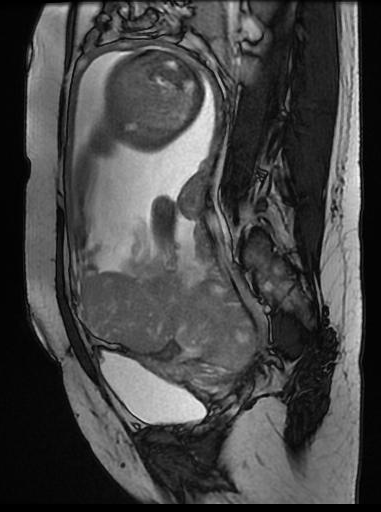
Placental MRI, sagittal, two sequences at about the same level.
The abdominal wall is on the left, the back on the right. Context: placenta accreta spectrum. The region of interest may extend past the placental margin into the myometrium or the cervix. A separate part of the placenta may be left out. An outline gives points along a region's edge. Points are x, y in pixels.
Image 1, balanced SSFP: placental region of interest, outline (198, 170) (209, 174) (210, 227) (260, 341) (229, 391) (211, 396) (178, 387) (126, 356) (119, 342) (95, 337) (80, 321) (75, 301) (84, 272) (137, 278) (122, 265) (128, 262) (157, 260) (187, 283) (203, 281) (198, 221) (179, 203).
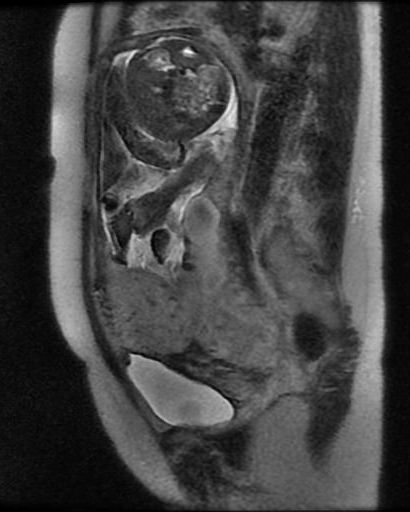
Image 2, single-shot turbo spin echo (ssh-TSE): region of interest, outline (232, 167) (233, 235) (277, 333) (266, 385) (244, 400) (160, 360) (131, 354) (104, 314) (96, 281) (96, 265) (106, 263) (169, 282) (183, 266) (185, 206) (216, 173).